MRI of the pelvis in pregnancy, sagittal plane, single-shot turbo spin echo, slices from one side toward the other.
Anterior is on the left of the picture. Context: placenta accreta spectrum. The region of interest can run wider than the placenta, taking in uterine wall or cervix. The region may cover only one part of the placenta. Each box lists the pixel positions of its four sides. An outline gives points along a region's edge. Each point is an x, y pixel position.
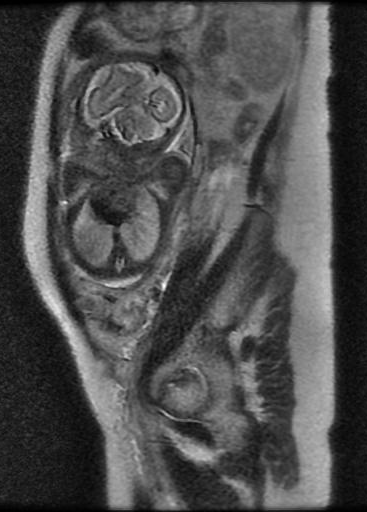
Image 1: placenta accreta region of interest, outline (181, 221) (175, 259) (144, 322) (119, 331) (101, 326) (78, 308) (69, 267) (77, 276) (111, 287) (137, 282) (153, 269).
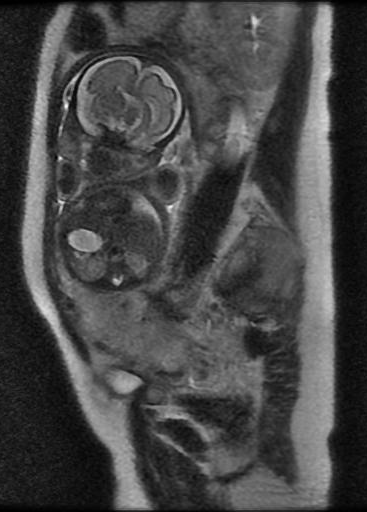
Image 2: region of interest, outline (182, 195) (181, 246) (162, 324) (152, 350) (142, 361) (122, 360) (96, 343) (72, 317) (60, 294) (54, 246) (65, 269) (85, 288) (120, 293) (141, 287) (155, 278) (165, 257).
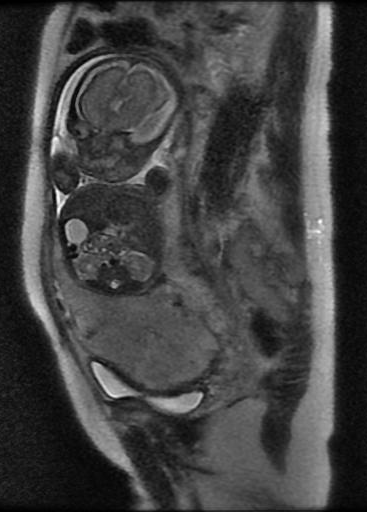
Image 3: region of interest, outline (184, 143) (194, 233) (206, 270) (231, 310) (231, 325) (201, 387) (158, 396) (92, 356) (77, 338) (50, 269) (51, 230) (77, 289) (110, 299) (157, 296) (168, 278) (163, 203) (174, 185) (170, 160).
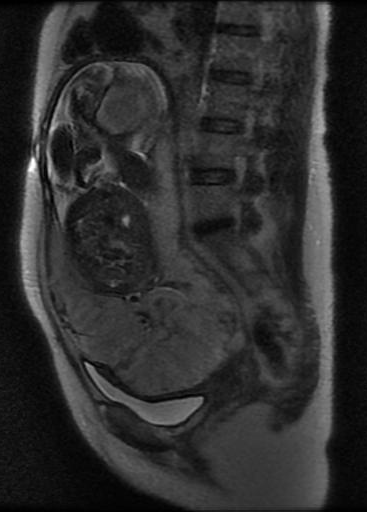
Image 4: region of interest, outline (176, 121) (185, 241) (233, 295) (251, 334) (248, 386) (229, 397) (202, 389) (153, 399) (121, 388) (73, 345) (48, 289) (51, 207) (70, 256) (98, 293) (134, 298) (161, 280) (148, 209) (156, 183) (152, 156) (161, 131).
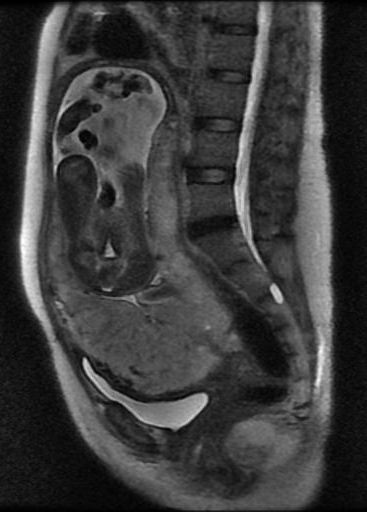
Image 5: region of interest, outline (172, 116) (185, 250) (232, 317) (241, 347) (221, 388) (142, 398) (101, 375) (61, 318) (45, 263) (48, 217) (51, 195) (80, 279) (97, 295) (138, 305) (137, 296) (157, 276) (148, 241) (148, 162) (157, 132).
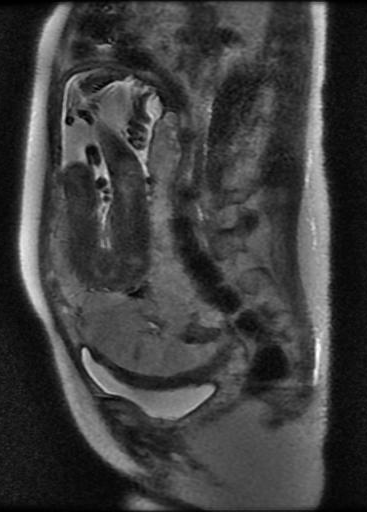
Image 6: region of interest, outline (165, 113) (175, 113) (181, 148) (170, 200) (176, 252) (188, 282) (234, 336) (231, 361) (201, 386) (184, 389) (139, 387) (116, 378) (72, 337) (48, 289) (42, 247) (54, 162) (70, 271) (87, 290) (141, 290) (149, 273) (153, 214) (148, 158).
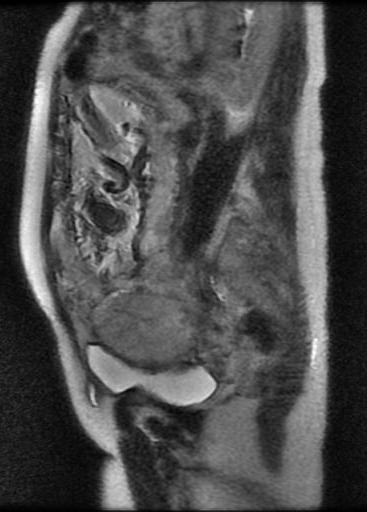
Image 7: region of interest, outline (142, 107) (157, 111) (172, 126) (184, 182) (178, 246) (213, 306) (200, 357) (183, 371) (136, 370) (85, 334) (52, 256) (51, 226) (57, 206) (70, 191) (76, 243) (93, 276) (113, 281) (127, 278) (139, 268) (133, 246) (143, 216) (151, 159) (149, 125).
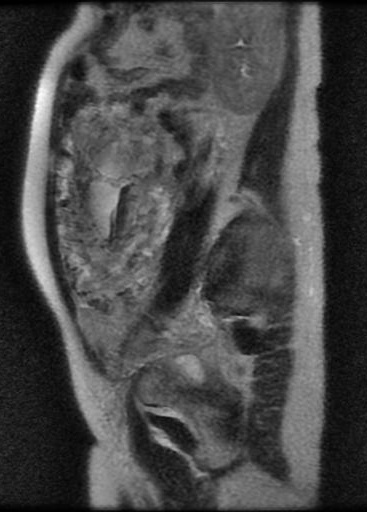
Image 8: region of interest, box left=55, top=109, right=180, bottom=309.